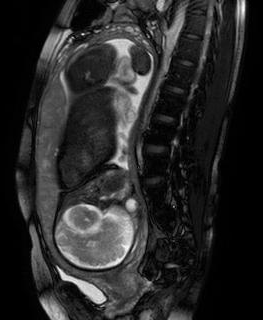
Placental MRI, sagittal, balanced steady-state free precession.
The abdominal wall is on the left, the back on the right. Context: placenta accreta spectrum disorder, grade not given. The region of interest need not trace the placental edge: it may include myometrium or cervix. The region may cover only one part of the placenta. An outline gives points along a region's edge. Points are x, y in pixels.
Position of the placenta accreta region of interest: outline (54, 76) (59, 78) (64, 111) (53, 157) (56, 195) (52, 217) (51, 242) (58, 256) (73, 269) (99, 274) (110, 270) (131, 268) (137, 280) (137, 291) (133, 298) (120, 298) (111, 294) (92, 279) (67, 274) (56, 262) (42, 233) (35, 197) (37, 182) (36, 136) (41, 96) (46, 85).
- The region spans about 70% of the picture's height.
- It fills about 5% of the picture.